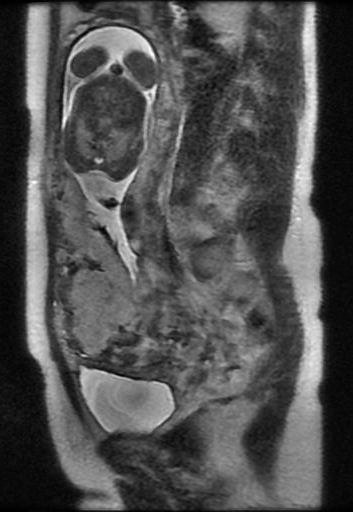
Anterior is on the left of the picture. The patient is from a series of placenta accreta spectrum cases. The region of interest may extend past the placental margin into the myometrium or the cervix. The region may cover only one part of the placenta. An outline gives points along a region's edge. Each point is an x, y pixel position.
Sagittal MRI of the gravid uterus, single-shot turbo spin echo (ssh-TSE).
Position of the placental region of interest: outline 160,51 176,60 178,93 164,197 168,230 184,263 245,325 258,348 242,387 184,399 152,377 88,366 60,336 52,311 56,167 86,196 86,220 104,230 130,276 139,276 141,258 119,213 147,156 159,103.
At its thickest the region measures about 30% of its long extent.